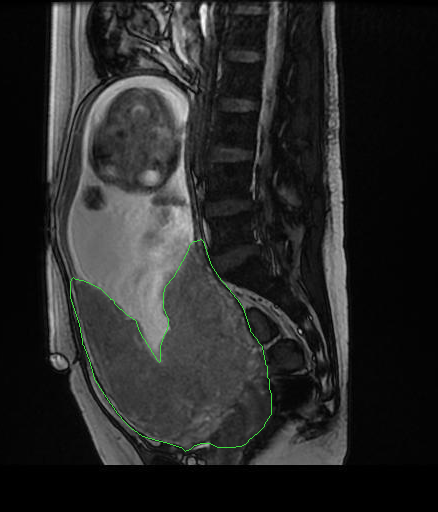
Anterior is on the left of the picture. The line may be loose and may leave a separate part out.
MRI of the pelvis in pregnancy, sagittal plane, balanced turbo field echo, with an outline drawn in.
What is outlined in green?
The placenta accreta region of interest. It is at most about 45% as thick as it is long. It spans about 40% of the picture's height.